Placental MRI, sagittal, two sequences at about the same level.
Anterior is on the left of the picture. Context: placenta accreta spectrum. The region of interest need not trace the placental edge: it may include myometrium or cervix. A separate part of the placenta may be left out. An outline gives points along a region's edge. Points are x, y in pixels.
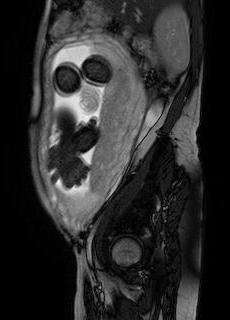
Image 1, balanced SSFP: region of interest for placenta accreta, outline 107,32 122,43 146,97 141,128 119,183 108,197 103,197 91,188 91,182 102,132 100,112 113,72 98,46 97,34.
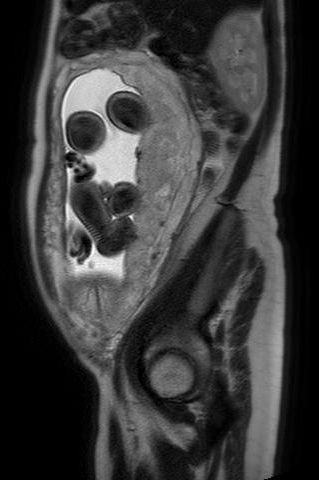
Image 2, single-shot fast spin echo: region of interest, outline 137,48 163,62 182,83 201,155 155,279 127,316 124,267 137,227 139,172 152,136 153,105 120,80 111,62.